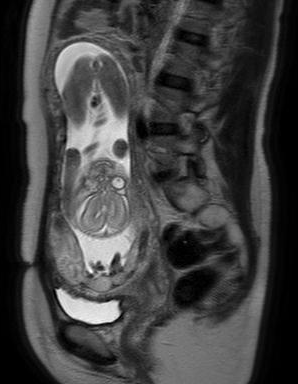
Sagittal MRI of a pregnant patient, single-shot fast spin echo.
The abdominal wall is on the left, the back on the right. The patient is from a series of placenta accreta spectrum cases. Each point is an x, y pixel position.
{"paraspinal muscle": "(237, 103), (234, 149) and (237, 192)", "fetal brain": "(106, 207)", "myometrium": "(146, 215)", "amniotic fluid": "(102, 249)", "rectum or sigmoid colon": "(188, 249) and (191, 289)", "placenta": "(74, 277)"}